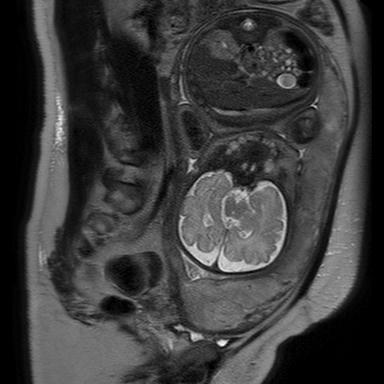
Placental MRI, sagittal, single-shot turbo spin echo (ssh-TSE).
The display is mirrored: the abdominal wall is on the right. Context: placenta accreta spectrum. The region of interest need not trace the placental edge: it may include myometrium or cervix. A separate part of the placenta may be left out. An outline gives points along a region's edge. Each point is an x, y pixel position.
The placenta accreta region of interest takes up about 8% of the picture's area.
{"placenta accreta region of interest": "outline 321,44 324,59 323,87 318,103 321,121 317,140 307,155 296,227 288,255 275,270 258,278 191,282 185,276 169,237 168,256 181,317 200,330 233,332 266,317 287,299 310,265 323,228 327,194 343,145 347,120 346,94 340,71 332,54"}